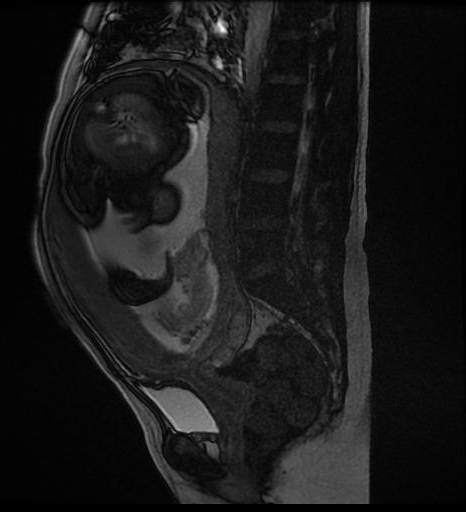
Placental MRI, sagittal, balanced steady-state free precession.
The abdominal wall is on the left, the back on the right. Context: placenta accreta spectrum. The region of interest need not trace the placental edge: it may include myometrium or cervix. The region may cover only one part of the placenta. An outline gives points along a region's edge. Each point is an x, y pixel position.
- From top to bottom the placenta accreta region of interest covers roughly 65% of the picture.
- It takes up about 7% of the picture's area.
Position of the placenta accreta region of interest: outline 216,83 231,93 239,110 242,143 236,189 236,262 238,280 249,312 247,332 237,352 229,362 216,369 249,389 246,402 228,405 209,398 189,384 159,383 142,378 114,353 70,290 49,239 47,220 55,185 63,210 86,244 113,296 134,313 166,352 189,354 201,345 217,316 218,307 219,279 206,205 209,130.